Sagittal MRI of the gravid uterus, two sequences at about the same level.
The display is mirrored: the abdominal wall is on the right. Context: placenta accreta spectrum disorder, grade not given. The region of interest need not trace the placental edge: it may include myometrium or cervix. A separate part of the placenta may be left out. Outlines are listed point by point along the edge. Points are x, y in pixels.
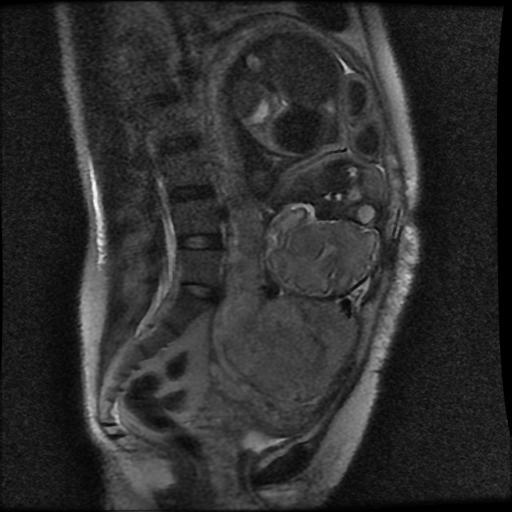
Image 1, single-shot turbo spin echo: placental region of interest, outline 223,170 225,266 204,428 232,439 250,428 301,432 348,373 360,325 350,309 321,299 263,292 259,211 238,179.
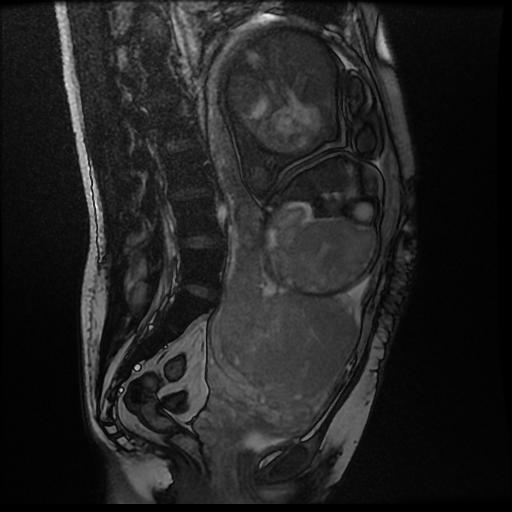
Image 2, BTFE (balanced gradient echo): region of interest, outline 240,204 228,206 226,274 207,332 211,390 197,416 198,428 217,442 251,428 283,437 304,430 345,382 358,338 339,300 299,292 260,295 259,220 252,206.